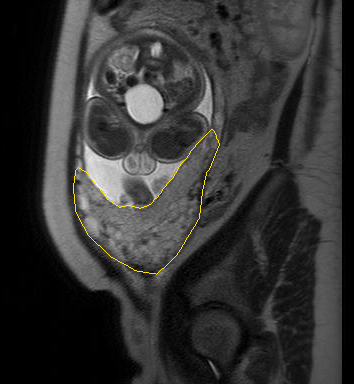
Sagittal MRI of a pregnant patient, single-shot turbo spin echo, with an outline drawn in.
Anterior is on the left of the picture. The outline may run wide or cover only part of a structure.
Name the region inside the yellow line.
The placenta accreta region of interest. It takes up about 6% of the picture's area. It spans about 35% of the picture's height.